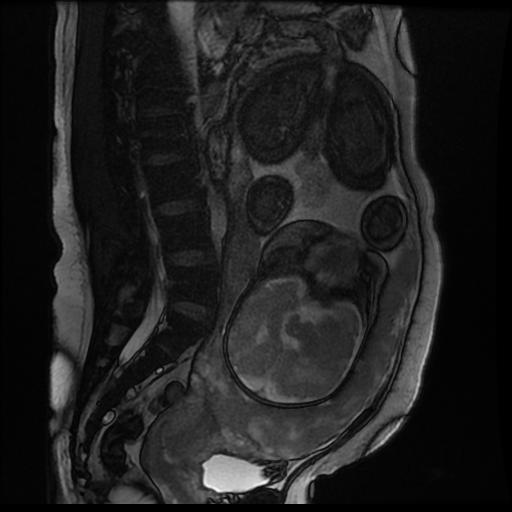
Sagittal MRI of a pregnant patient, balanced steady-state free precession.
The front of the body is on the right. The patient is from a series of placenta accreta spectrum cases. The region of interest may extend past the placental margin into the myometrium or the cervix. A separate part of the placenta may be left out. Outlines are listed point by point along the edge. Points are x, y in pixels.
From top to bottom the region of interest for placenta accreta covers roughly 50% of the picture. It fills about 7% of the picture.
{"region of interest for placenta accreta": "outline 229,196 217,315 182,397 157,421 158,447 186,463 218,453 253,459 291,457 329,441 383,376 413,302 416,240 396,259 363,357 347,387 311,408 249,406 233,390 220,359 222,325 258,255 256,241"}